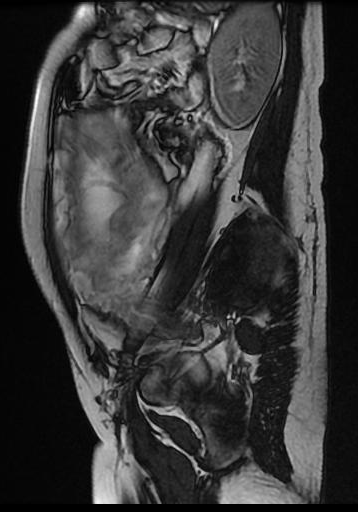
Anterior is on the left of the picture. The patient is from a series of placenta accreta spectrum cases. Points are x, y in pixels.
Sagittal MRI of the gravid uterus, balanced SSFP.
Maternal kidney: (233, 35) and (239, 108).
Placenta: (125, 143).
Paraspinal muscle: (267, 155).
Iliopsoas muscle: (188, 253).
Gluteal muscle: (277, 367).
Subcutaneous fat: (117, 476).